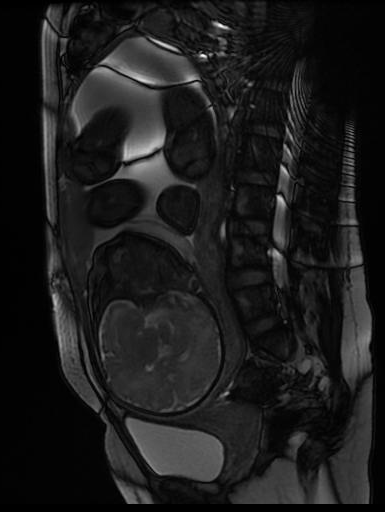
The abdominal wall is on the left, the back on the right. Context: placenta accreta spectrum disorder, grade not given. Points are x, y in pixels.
MRI of the pelvis in pregnancy, sagittal plane, balanced SSFP.
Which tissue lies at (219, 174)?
Placenta.
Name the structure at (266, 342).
Maternal vertebral body.
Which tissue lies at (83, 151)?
Fetal limb.
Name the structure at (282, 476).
Gluteal muscle.
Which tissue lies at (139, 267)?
Fetal trunk.